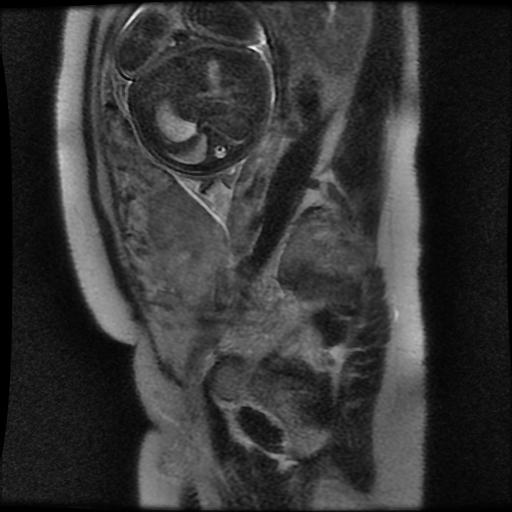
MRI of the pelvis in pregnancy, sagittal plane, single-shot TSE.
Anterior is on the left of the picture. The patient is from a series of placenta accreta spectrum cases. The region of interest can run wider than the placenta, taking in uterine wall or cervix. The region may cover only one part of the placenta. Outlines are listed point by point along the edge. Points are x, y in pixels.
Placental region of interest: outline (273, 153) (249, 244) (245, 256) (233, 264) (231, 290) (218, 325) (163, 323) (151, 308) (126, 248) (125, 215) (130, 199) (148, 182) (172, 180) (225, 235) (228, 208) (242, 167) (253, 157).
The region is at most about 50% as thick as it is long.